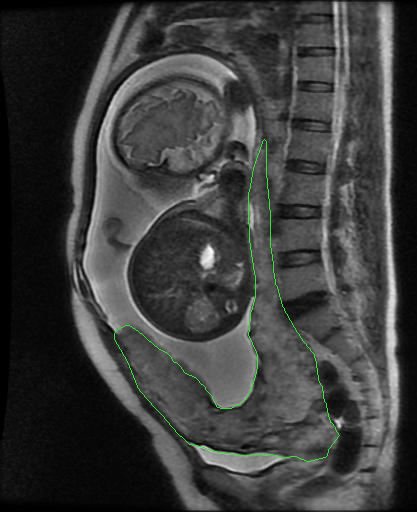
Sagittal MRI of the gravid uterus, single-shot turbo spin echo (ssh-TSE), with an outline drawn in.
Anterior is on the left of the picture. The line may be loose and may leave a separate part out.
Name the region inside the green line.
The placental region of interest. It spans about 60% of the picture's height. It takes up about 9% of the picture's area.